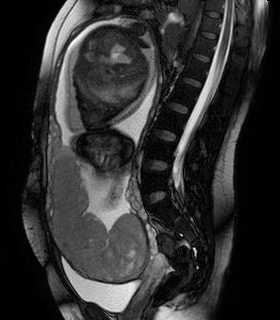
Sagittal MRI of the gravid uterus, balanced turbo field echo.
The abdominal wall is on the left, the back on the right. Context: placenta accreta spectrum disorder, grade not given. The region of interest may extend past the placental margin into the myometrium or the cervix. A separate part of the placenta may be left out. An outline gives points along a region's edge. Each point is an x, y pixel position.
The placental region of interest spans about 40% of the picture's height.
Position of the placental region of interest: outline 61,147 73,150 88,197 81,216 97,217 108,232 125,215 137,218 124,197 134,175 148,221 156,233 159,253 156,264 137,280 113,282 86,277 69,264 52,239 46,221 47,184 52,161.